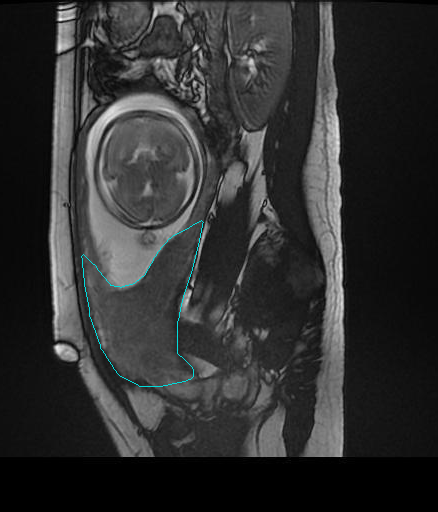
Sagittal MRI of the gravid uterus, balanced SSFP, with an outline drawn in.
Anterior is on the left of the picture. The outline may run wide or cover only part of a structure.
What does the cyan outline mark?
The region of interest for placenta accreta. It fills about 5% of the picture.